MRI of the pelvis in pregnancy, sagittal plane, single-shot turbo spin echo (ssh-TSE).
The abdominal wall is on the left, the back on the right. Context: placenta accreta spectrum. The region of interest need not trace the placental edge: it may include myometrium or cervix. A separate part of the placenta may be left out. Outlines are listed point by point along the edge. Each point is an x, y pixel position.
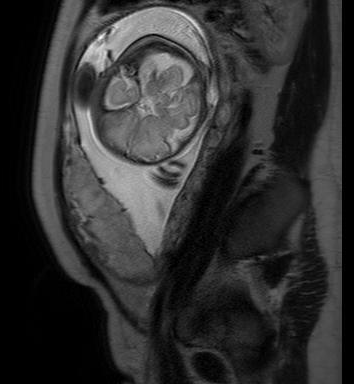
Measurements: The placental region of interest fills about 4% of the picture. It spans about 35% of the picture's height.
Placental region of interest: outline 74,143 95,182 120,205 141,251 150,254 156,265 153,278 134,283 108,272 70,223 61,194 60,166.